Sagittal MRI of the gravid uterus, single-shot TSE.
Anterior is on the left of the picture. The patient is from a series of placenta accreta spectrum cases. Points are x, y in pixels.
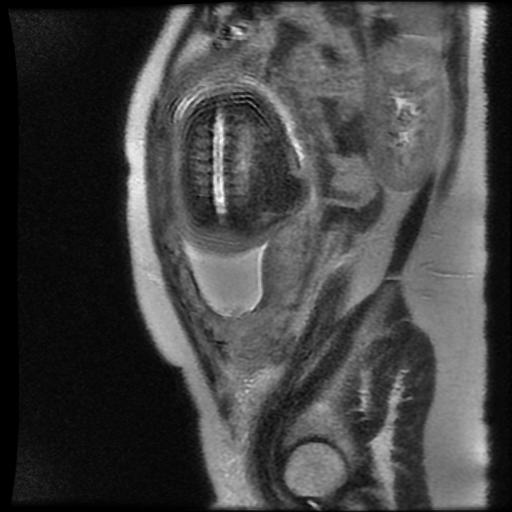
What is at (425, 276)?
Subcutaneous fat.
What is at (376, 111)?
Maternal kidney.
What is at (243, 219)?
Fetal trunk.